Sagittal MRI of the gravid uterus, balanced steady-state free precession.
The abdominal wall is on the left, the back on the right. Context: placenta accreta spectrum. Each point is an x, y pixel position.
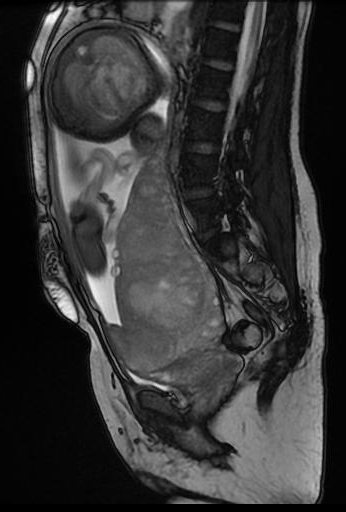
{"maternal vertebral body": "(211, 125)", "placenta": "(137, 248) and (165, 297)", "subcutaneous fat": "(291, 401) and (295, 468)"}